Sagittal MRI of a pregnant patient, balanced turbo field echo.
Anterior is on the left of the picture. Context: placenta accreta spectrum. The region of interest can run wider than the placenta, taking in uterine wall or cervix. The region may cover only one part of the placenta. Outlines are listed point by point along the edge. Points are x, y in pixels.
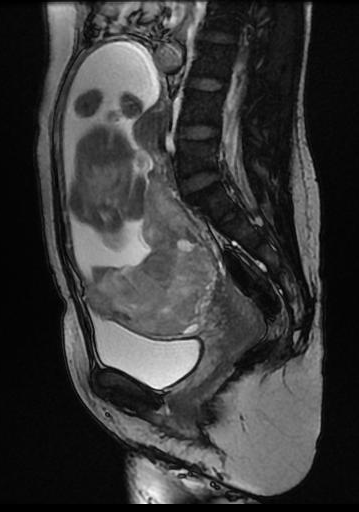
Placental region of interest: outline 163,156 176,198 207,223 226,276 256,310 257,334 238,351 142,336 96,316 85,296 84,283 147,257 147,191.
The region takes up about 9% of the picture's area.